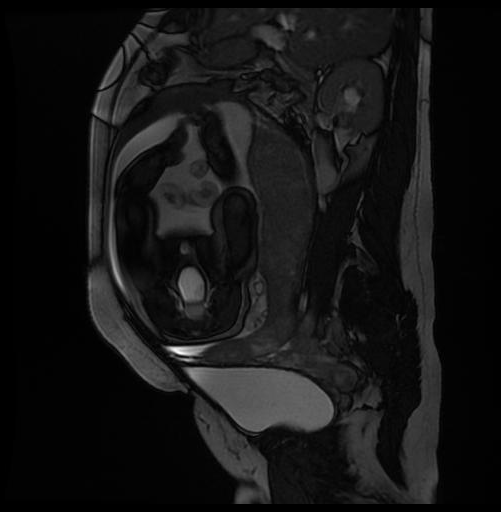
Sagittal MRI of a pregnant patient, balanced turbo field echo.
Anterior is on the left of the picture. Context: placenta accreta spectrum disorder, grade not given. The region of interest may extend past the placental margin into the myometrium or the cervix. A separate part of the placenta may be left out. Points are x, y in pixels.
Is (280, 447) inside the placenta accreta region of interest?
No, it lies outside the region.
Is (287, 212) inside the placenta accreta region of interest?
Yes, it is inside.